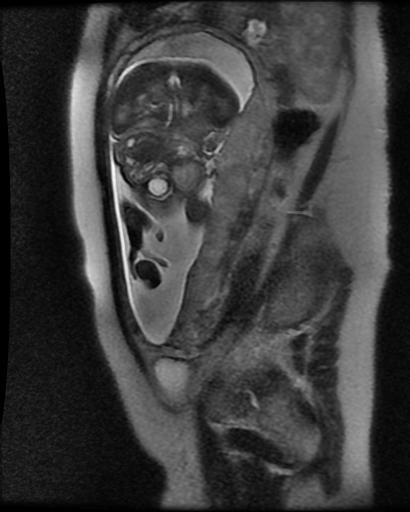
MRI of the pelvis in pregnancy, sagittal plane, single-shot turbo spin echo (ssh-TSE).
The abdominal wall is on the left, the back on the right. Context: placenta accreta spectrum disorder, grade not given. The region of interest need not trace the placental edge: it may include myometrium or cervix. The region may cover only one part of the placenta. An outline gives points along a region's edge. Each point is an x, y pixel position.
Position of the placental region of interest: outline 257,87 270,128 268,168 227,276 214,334 201,353 188,358 165,344 176,333 210,224 221,154.
- From top to bottom the region covers roughly 55% of the picture.